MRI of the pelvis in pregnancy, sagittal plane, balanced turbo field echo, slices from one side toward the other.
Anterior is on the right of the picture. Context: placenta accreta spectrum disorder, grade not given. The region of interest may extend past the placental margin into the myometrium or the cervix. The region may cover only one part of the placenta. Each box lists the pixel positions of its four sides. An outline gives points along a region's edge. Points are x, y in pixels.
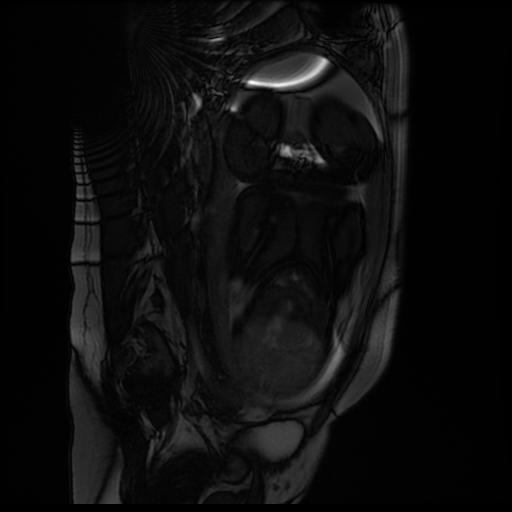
Image 1: placental region of interest, outline (224, 118) (221, 118) (214, 131) (216, 181) (210, 218) (207, 279) (216, 360) (233, 387) (236, 383) (229, 356) (224, 279) (226, 228) (233, 203) (233, 189) (222, 162) (220, 138).
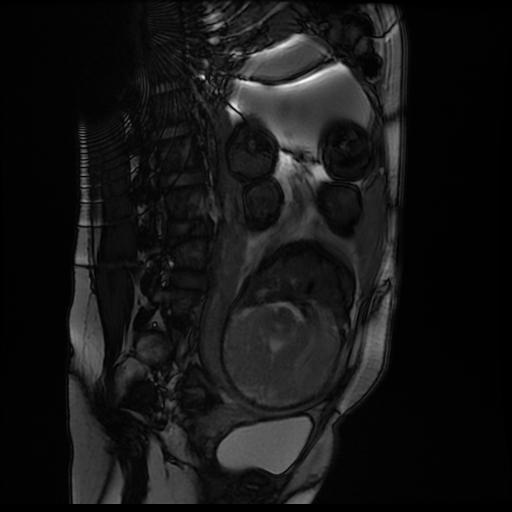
Image 2: region of interest, outline (224, 111) (215, 135) (220, 178) (219, 234) (214, 278) (203, 307) (202, 354) (212, 380) (234, 398) (218, 364) (218, 336) (225, 310) (236, 288) (244, 242) (236, 189) (221, 156) (227, 127).
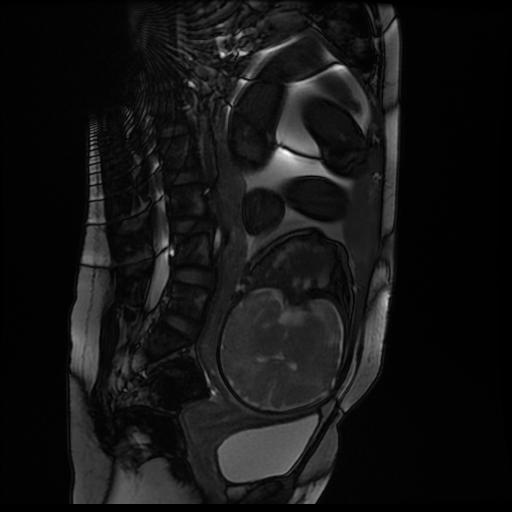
Image 3: region of interest, box left=344, top=152, right=382, bottom=295.
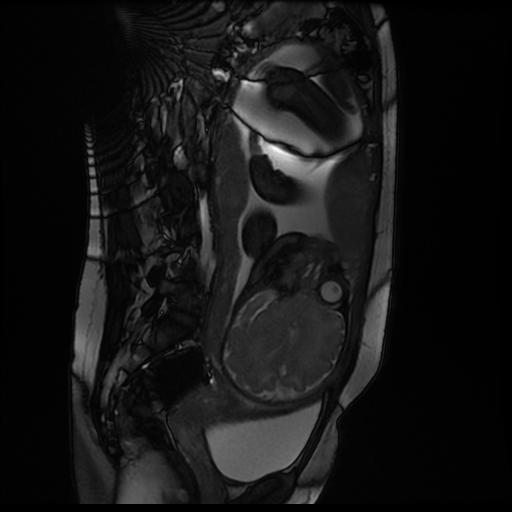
Image 4: region of interest, box left=327, top=150, right=379, bottom=279.
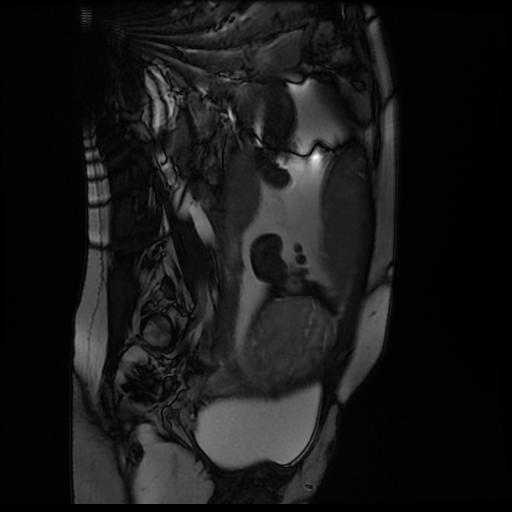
Image 5: region of interest, box left=322, top=143, right=372, bottom=299.
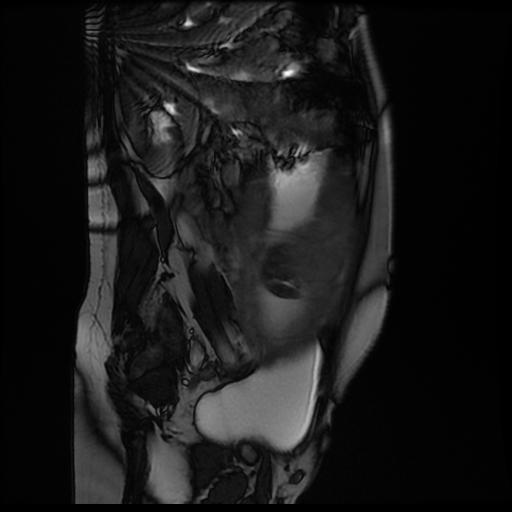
Image 6: region of interest, outline (335, 156) (323, 185) (314, 223) (299, 227) (294, 239) (303, 270) (301, 318) (270, 344) (260, 335) (251, 307) (252, 277) (261, 245) (268, 194) (262, 164) (258, 160) (239, 200) (231, 240) (234, 298) (243, 333) (260, 360) (276, 359) (315, 334) (332, 313) (351, 263) (357, 227) (354, 182) (343, 162).
The region is largest on image 6.